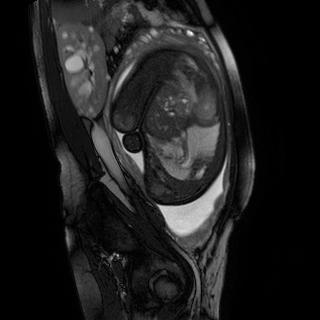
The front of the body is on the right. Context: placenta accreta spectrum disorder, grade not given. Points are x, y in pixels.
Placental MRI, sagittal, BTFE (balanced gradient echo).
Position of the fetal limb: (152, 71), (207, 109) and (135, 140).
Position of the fetal trunk: (178, 86) and (174, 150).